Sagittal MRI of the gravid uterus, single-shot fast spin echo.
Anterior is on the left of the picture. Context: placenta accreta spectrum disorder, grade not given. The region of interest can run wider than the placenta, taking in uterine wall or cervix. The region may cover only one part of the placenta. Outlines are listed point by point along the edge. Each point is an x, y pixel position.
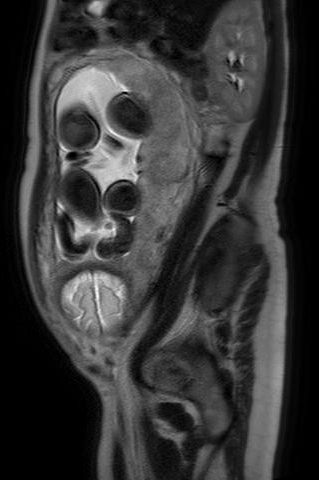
Placental region of interest: outline 109,46 141,46 167,66 191,91 203,128 195,190 168,236 140,310 134,314 133,257 141,205 138,162 141,148 151,138 153,123 147,101 89,61.
The region fills about 8% of the picture. From top to bottom the region covers roughly 55% of the picture.